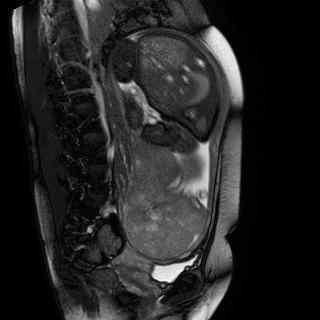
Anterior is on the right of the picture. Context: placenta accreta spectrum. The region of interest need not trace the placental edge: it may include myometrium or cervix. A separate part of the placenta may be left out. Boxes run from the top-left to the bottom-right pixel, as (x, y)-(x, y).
MRI of the pelvis in pregnancy, sagittal plane, balanced SSFP.
Measurements: The placenta accreta region of interest fills about 8% of the picture.
Placenta accreta region of interest: box (112, 128)-(210, 263).